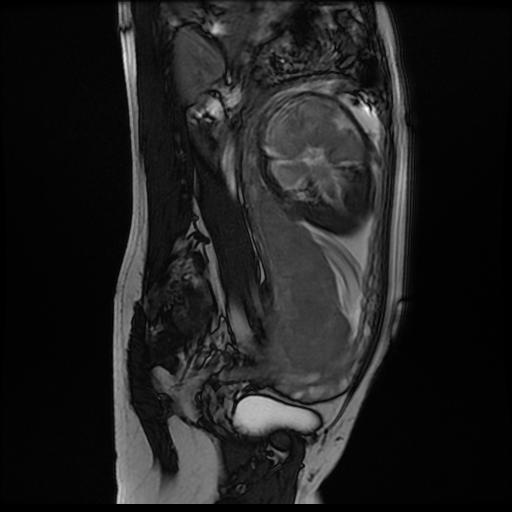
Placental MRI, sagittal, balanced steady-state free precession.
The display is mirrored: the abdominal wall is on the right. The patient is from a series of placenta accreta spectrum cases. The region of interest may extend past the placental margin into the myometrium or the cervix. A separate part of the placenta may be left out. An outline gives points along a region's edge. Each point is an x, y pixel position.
Position of the placenta accreta region of interest: outline (254, 184) (243, 187) (266, 278) (263, 371) (274, 387) (300, 401) (337, 395) (363, 362) (345, 342) (348, 329) (336, 310) (331, 271) (308, 230) (286, 219).
- The region takes up about 5% of the picture's area.
- It is at most about 35% as thick as it is long.